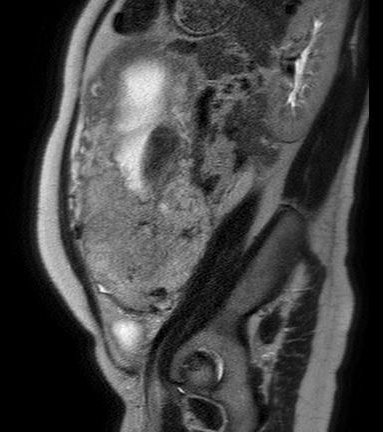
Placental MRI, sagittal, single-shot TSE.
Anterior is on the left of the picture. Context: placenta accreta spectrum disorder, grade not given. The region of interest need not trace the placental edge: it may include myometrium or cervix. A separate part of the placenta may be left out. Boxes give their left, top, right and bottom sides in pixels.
Measurements: The placental region of interest is at most about 65% as thick as it is long.
Placental region of interest: box left=69, top=152, right=212, bottom=314.